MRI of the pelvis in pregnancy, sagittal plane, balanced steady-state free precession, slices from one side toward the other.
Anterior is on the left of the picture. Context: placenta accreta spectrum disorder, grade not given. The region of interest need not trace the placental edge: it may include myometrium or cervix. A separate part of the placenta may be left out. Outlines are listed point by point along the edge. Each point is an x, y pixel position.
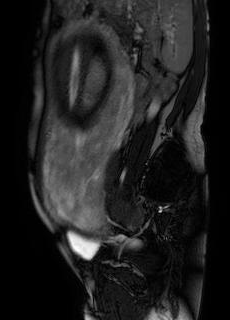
Image 1: placental region of interest, outline 109,29 125,46 132,70 134,98 131,120 123,139 105,159 103,194 106,234 85,235 65,225 43,207 45,141 51,116 57,118 82,158 87,135 102,120 118,89 117,67 110,45.
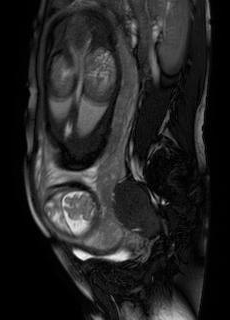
Image 2: region of interest, outline 124,31 136,68 138,98 124,155 126,172 112,187 113,207 123,233 117,246 107,254 90,250 83,244 91,240 103,224 105,209 97,190 99,170 109,145 124,81 124,64 118,49 119,34.
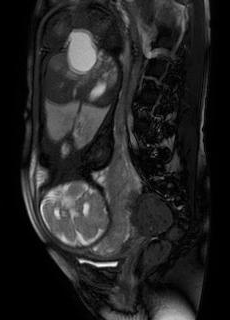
Image 3: region of interest, outline 121,103 127,149 133,168 142,182 141,193 133,201 130,210 130,219 133,228 142,237 137,249 121,257 96,258 87,253 107,237 114,221 107,178 113,162 116,113.
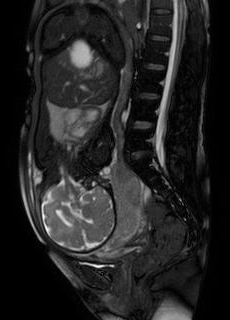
Image 4: region of interest, outline 124,28 131,39 133,71 129,94 120,118 122,127 121,154 123,166 143,186 142,207 146,226 141,234 146,242 142,248 130,251 123,256 105,258 91,254 108,243 115,234 118,225 118,208 110,175 117,164 118,144 115,116 125,81 128,58.
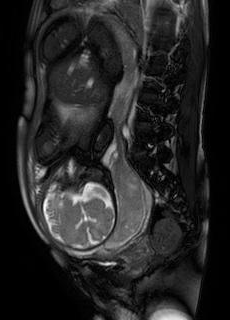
Image 5: region of interest, outline 107,13 121,22 139,48 138,78 129,111 119,130 121,136 126,140 124,158 138,176 150,186 151,207 149,220 142,236 129,247 114,255 96,257 95,255 107,245 113,236 119,219 119,198 115,179 115,163 119,153 119,140 112,114 122,93 126,77 124,50.
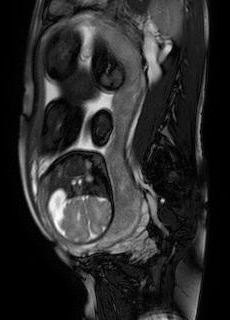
Image 6: region of interest, outline 99,18 129,38 142,60 142,87 124,143 135,183 147,201 148,222 138,236 91,252 116,217 115,193 105,156 115,137 113,99 126,79 125,64 102,35.
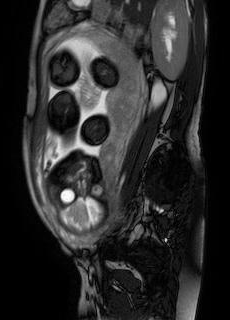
Image 7: region of interest, outline 99,27 108,27 127,39 137,55 149,90 136,132 125,152 115,214 104,185 100,151 113,133 114,120 107,102 121,83 122,69 111,55 86,34.
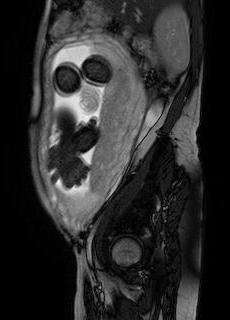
Image 8: region of interest, outline 107,32 122,43 146,97 141,128 119,183 108,197 103,197 91,188 91,182 102,132 100,112 113,72 98,46 97,34.
The region is largest on image 1.